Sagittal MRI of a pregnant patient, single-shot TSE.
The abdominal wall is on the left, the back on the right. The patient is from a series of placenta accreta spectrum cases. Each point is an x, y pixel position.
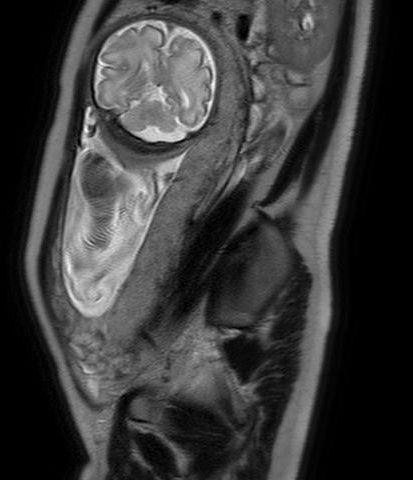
Position of the fetal brain: (134, 45) and (114, 90).
Position of the maternal kidney: (309, 46).
Position of the paraspinal muscle: (309, 147).
Position of the placenta: (139, 287).